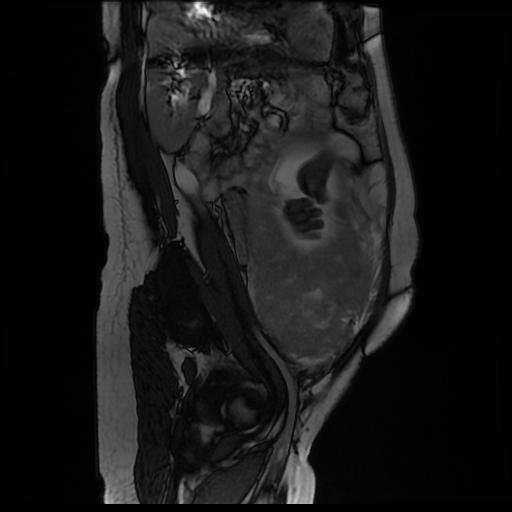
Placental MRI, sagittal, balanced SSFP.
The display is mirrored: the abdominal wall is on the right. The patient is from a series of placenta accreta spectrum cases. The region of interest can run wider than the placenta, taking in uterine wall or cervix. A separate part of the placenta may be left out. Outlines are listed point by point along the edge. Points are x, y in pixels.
- The placental region of interest takes up about 5% of the picture's area.
Placental region of interest: outline 262,181 252,185 249,203 257,311 282,349 322,356 355,326 366,294 365,258 339,206 339,228 323,245 306,255 292,248.